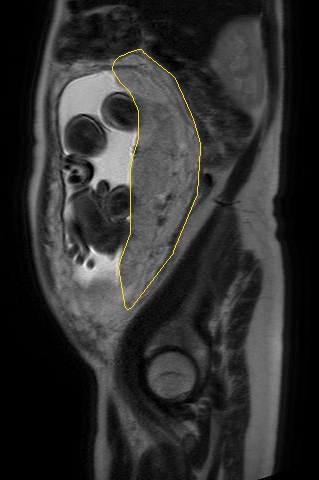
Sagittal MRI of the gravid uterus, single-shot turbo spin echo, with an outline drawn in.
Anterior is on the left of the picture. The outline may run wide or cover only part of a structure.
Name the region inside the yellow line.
The placental region of interest. It is at most about 25% as thick as it is long. It takes up about 8% of the picture's area.